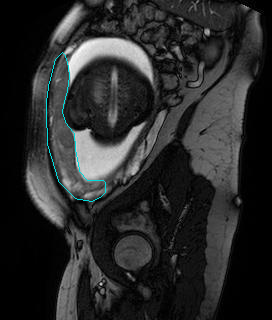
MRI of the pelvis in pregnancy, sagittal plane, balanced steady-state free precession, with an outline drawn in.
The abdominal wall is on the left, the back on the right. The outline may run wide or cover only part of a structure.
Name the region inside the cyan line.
The region of interest for placenta accreta. It spans about 45% of the picture's height. It takes up about 3% of the picture's area.